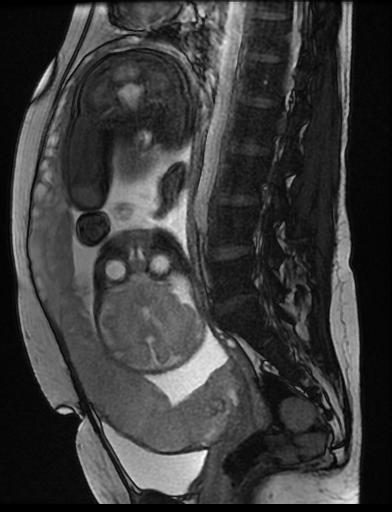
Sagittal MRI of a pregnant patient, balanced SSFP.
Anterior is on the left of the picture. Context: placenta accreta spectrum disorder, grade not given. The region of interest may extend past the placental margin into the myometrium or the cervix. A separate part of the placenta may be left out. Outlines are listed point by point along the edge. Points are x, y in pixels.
Region of interest for placenta accreta: outline 59,208 68,212 70,220 73,274 69,288 80,299 89,332 105,357 117,369 147,379 163,395 169,409 179,409 216,370 244,352 269,415 263,428 237,445 165,453 117,432 94,410 82,392 60,335 35,294 27,253 29,226.
The region fills about 9% of the picture.